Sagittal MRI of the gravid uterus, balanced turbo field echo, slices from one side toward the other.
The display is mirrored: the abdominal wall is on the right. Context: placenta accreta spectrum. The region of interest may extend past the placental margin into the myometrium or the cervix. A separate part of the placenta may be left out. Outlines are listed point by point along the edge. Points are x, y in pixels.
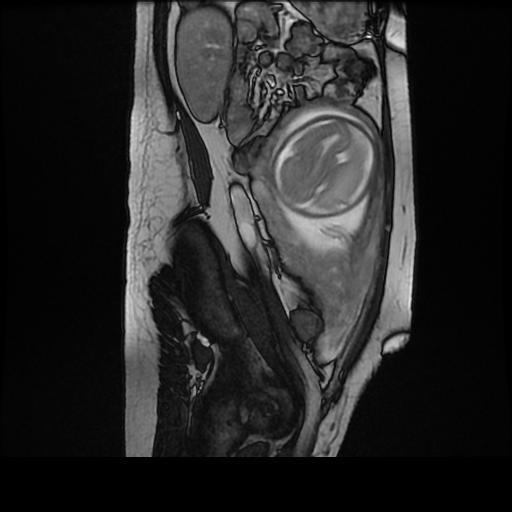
Image 1: placental region of interest, outline 258,178 258,197 265,225 279,259 299,278 323,311 327,329 319,344 323,364 343,345 365,300 380,226 381,181 368,217 349,253 334,248 317,254 290,228 280,206.
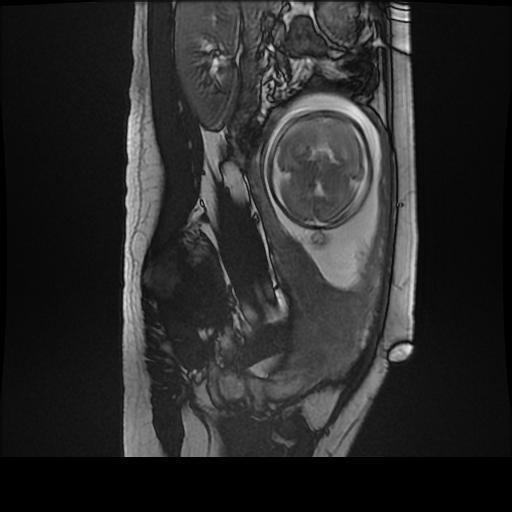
Image 2: region of interest, outline 265,222 291,321 291,353 276,367 275,376 304,384 327,384 346,374 364,348 375,316 383,256 356,287 334,286 319,274 297,240.
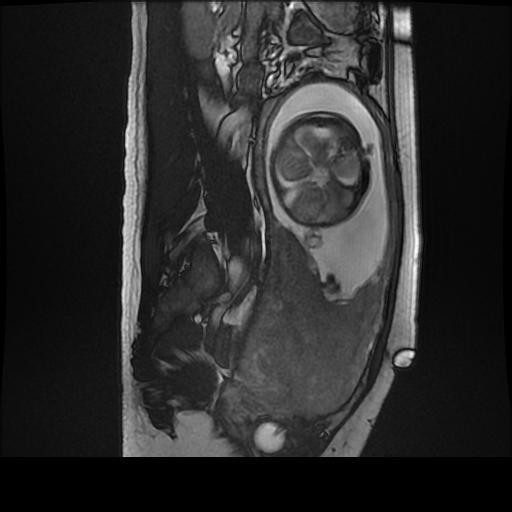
Image 3: region of interest, outline 269,216 267,259 223,404 241,422 324,417 343,408 361,379 390,284 389,257 361,292 330,302 321,294 311,256.
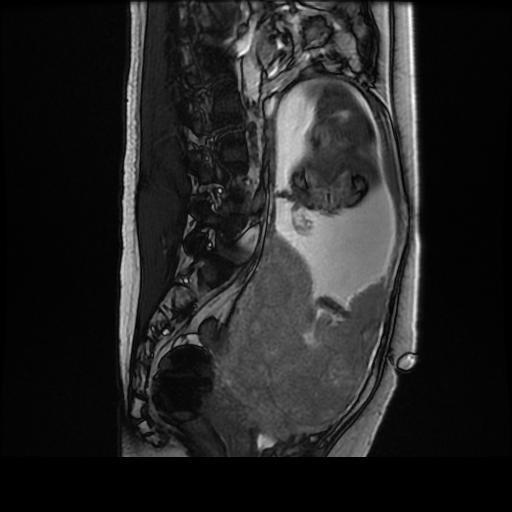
Image 4: region of interest, outline 270,225 209,396 227,442 242,446 252,429 281,441 298,432 319,434 342,417 369,377 385,322 386,287 376,284 357,296 347,317 332,323 324,314 313,341 304,340 313,318 309,272.
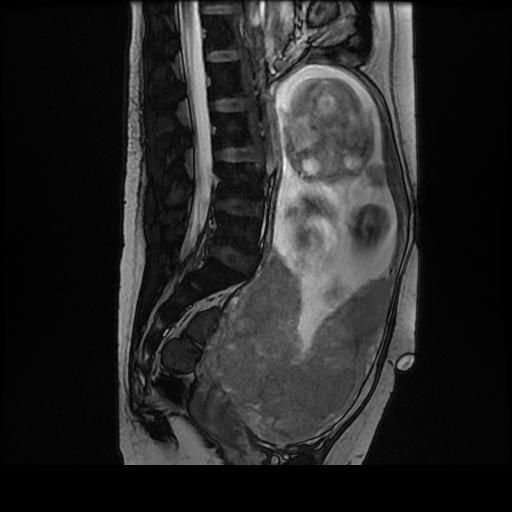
Image 5: region of interest, outline 265,245 221,311 192,402 208,434 246,449 248,431 280,448 305,442 340,420 375,356 394,285 387,277 361,289 322,320 305,353 294,359 300,291.
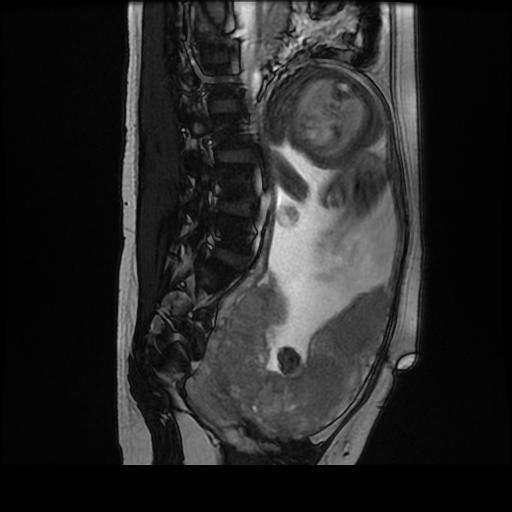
Image 6: region of interest, outline 258,253 253,269 221,305 200,365 185,382 186,396 223,433 245,419 287,440 321,430 349,406 383,343 391,293 384,284 358,297 316,328 299,370 275,375 267,369 264,332 286,319 286,307.
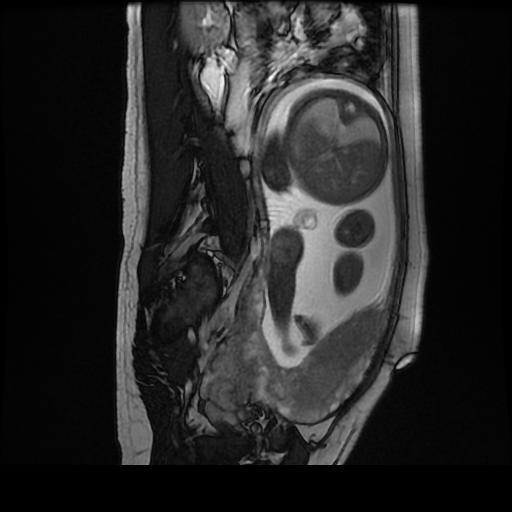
Image 7: region of interest, outline 259,256 229,333 203,370 203,400 222,410 256,401 299,425 324,422 348,402 378,355 390,312 370,309 292,366 276,368 264,352 260,316 268,281.
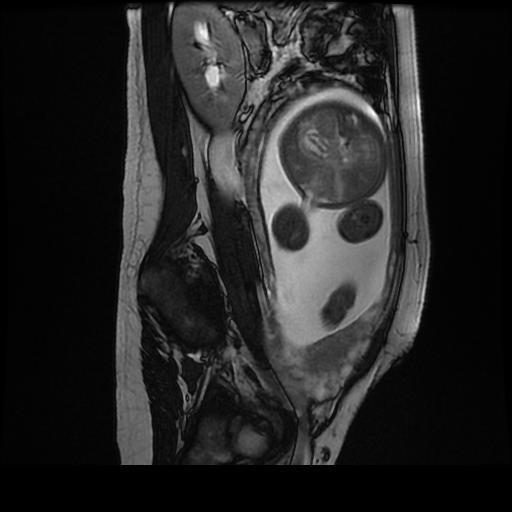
Image 8: region of interest, outline 384,298 337,332 295,347 282,334 272,313 270,362 291,397 313,401 335,395 369,355 383,318.